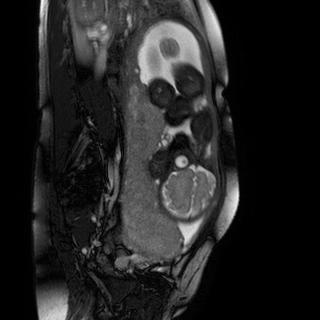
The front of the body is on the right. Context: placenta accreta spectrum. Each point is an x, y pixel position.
Placental MRI, sagittal, balanced turbo field echo.
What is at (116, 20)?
Maternal bowel.
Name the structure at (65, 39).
Paraspinal muscle.
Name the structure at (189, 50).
Amniotic fluid.
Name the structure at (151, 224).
Placenta.
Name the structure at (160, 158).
Fetal limb.